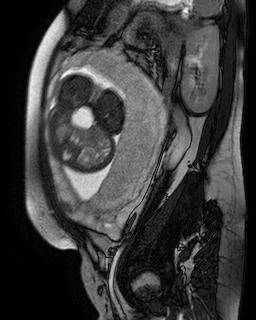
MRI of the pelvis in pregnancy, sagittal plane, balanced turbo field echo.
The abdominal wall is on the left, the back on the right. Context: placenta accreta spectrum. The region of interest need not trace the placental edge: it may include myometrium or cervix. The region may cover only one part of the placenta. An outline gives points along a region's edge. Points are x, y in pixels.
The region of interest for placenta accreta fills about 10% of the picture. It spans about 55% of the picture's height.
Region of interest for placenta accreta: outline 90,46 121,50 149,75 167,100 168,126 144,192 102,224 85,226 71,216 98,192 107,177 120,145 128,103 124,91 92,64 60,73 64,63 82,47.